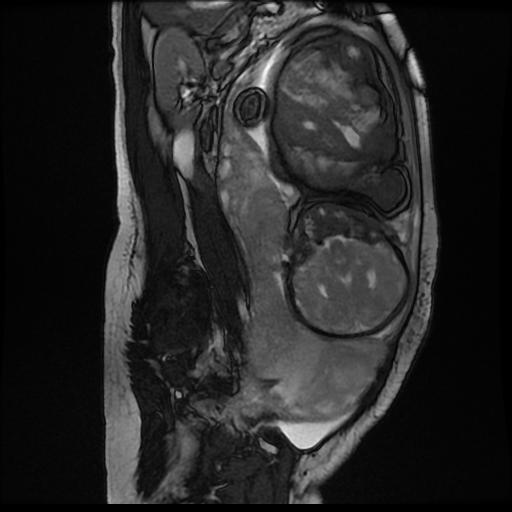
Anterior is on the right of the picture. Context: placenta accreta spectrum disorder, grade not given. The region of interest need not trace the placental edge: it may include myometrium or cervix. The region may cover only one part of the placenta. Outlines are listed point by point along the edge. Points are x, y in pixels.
MRI of the pelvis in pregnancy, sagittal plane, balanced steady-state free precession.
Measurements: The placental region of interest takes up about 7% of the picture's area. From top to bottom the region covers roughly 60% of the picture.
Position of the placental region of interest: outline 228,116 220,128 220,202 236,234 251,310 241,390 247,406 262,416 320,423 361,397 388,346 380,337 318,340 293,316 275,276 285,225 282,201 253,143.